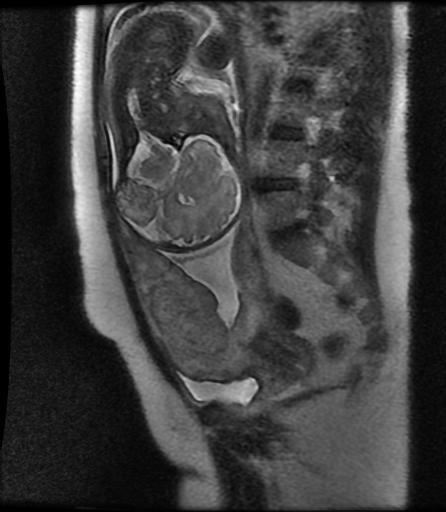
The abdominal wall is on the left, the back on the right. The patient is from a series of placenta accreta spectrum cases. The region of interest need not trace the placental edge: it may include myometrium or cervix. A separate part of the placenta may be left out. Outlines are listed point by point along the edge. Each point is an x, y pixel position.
Sagittal MRI of a pregnant patient, single-shot turbo spin echo (ssh-TSE).
The placental region of interest spans about 35% of the picture's height. It takes up about 7% of the picture's area.
Position of the placental region of interest: outline 248,206 264,288 282,325 311,351 302,379 287,380 259,371 217,382 196,379 179,370 147,315 126,255 128,229 147,248 160,252 206,288 215,302 213,312 224,331 230,332 241,310 233,254.